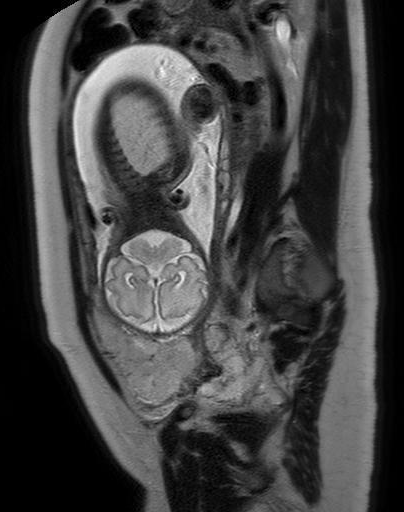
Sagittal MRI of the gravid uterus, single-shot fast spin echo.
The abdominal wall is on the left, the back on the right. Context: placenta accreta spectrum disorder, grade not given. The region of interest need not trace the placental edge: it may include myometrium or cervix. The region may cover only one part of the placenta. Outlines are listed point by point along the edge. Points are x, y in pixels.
The region of interest for placenta accreta takes up about 5% of the picture's area. From top to bottom the region covers roughly 25% of the picture.
Region of interest for placenta accreta: outline 215,277 250,357 247,386 239,399 206,397 190,390 151,405 145,403 108,352 93,309 100,303 140,336 170,341 192,333 203,321 214,298.